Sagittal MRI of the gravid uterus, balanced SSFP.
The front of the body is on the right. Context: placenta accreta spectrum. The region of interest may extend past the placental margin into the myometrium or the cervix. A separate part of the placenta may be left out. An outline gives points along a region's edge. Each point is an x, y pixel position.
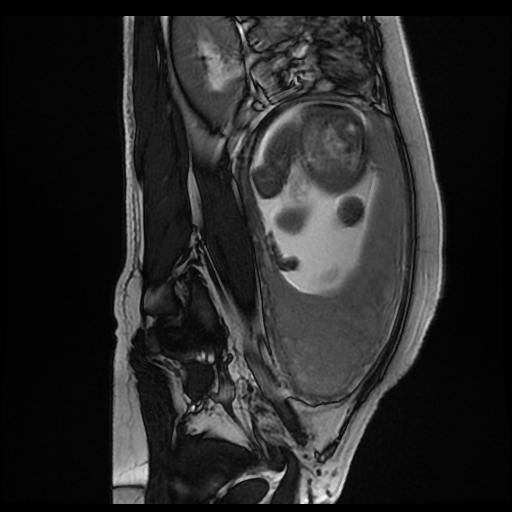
Placental region of interest: outline (367, 109) (376, 193) (354, 279) (340, 293) (316, 299) (291, 287) (267, 261) (258, 268) (267, 340) (283, 384) (310, 405) (338, 400) (357, 385) (383, 349) (401, 302) (407, 243) (402, 167).
The region spans about 60% of the picture's height.